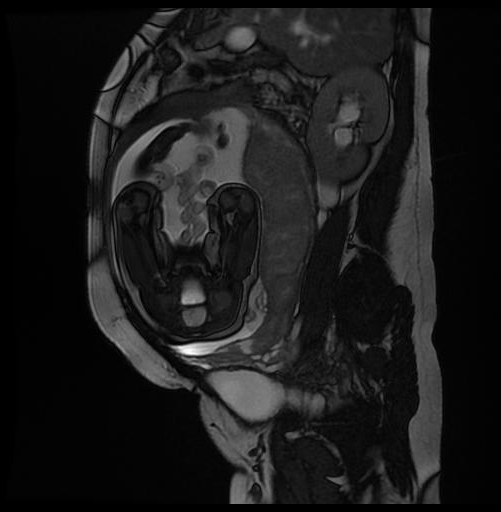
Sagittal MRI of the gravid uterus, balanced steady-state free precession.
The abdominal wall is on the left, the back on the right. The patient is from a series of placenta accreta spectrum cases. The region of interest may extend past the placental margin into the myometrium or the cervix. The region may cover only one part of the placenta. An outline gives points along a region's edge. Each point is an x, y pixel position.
Measurements: The region of interest for placenta accreta is at most about 25% as thick as it is long. From top to bottom the region covers roughly 50% of the picture.
Position of the region of interest for placenta accreta: outline (267, 111) (283, 118) (302, 142) (315, 180) (315, 218) (298, 290) (299, 325) (293, 349) (281, 365) (211, 366) (213, 352) (250, 334) (268, 308) (262, 273) (265, 205) (261, 193) (247, 179) (244, 160) (251, 129).